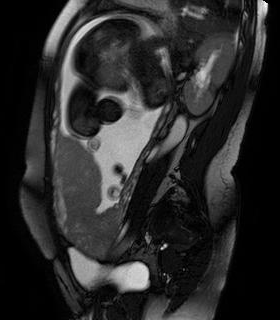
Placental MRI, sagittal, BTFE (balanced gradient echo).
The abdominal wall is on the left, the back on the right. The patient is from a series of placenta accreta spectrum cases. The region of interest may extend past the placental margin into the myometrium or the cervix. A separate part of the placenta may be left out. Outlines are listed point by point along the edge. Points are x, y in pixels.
- The placental region of interest fills about 6% of the picture.
Position of the placental region of interest: outline (60, 135) (75, 142) (98, 167) (99, 199) (94, 212) (104, 214) (117, 203) (122, 204) (118, 228) (99, 259) (65, 238) (56, 221) (51, 142).